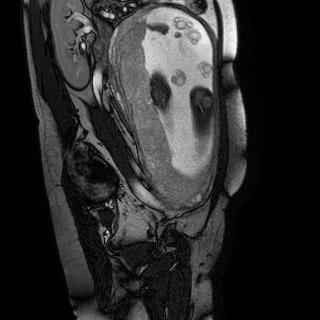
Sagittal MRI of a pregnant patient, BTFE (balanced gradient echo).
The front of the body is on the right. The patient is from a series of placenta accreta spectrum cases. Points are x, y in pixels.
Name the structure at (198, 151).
Amniotic fluid.
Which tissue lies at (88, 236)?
Gluteal muscle.
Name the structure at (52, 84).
Paraspinal muscle.
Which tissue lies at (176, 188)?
Placenta.
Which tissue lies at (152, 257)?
Hip or thigh muscle.